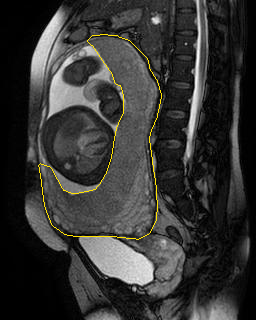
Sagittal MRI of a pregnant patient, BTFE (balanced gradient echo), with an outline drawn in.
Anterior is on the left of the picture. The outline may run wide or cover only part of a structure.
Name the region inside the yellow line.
The placental region of interest. It takes up about 13% of the picture's area. It spans about 65% of the picture's height.